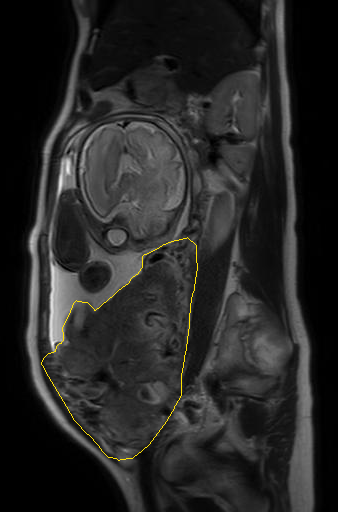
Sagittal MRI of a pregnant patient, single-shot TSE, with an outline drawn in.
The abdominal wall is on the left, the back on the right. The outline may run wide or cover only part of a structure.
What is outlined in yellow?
The placental region of interest. It fills about 11% of the picture.